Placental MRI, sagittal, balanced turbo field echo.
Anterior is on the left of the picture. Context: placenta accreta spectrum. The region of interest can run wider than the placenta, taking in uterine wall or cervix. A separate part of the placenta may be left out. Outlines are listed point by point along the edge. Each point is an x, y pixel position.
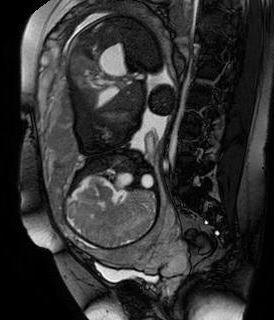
Region of interest for placenta accreta: outline 65,80 71,111 69,128 76,148 70,169 62,182 60,209 66,227 77,240 97,250 115,251 139,243 154,227 161,214 162,195 155,167 154,153 162,143 159,154 161,178 166,194 179,219 173,242 158,257 123,267 109,265 87,253 70,240 61,229 46,189 43,151 45,132.
- The region takes up about 6% of the picture's area.